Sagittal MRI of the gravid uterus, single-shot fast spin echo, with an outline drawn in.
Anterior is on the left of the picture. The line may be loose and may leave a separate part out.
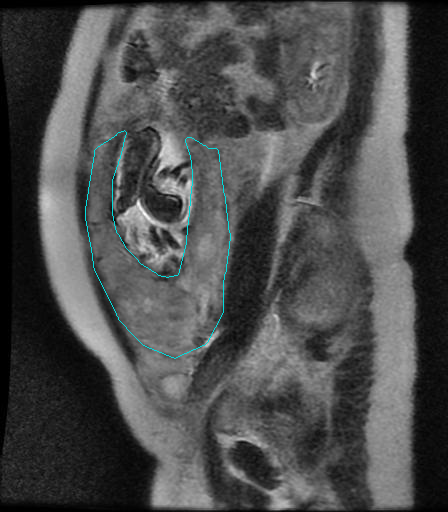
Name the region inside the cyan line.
The placenta accreta region of interest. From top to bottom the region covers roughly 45% of the picture.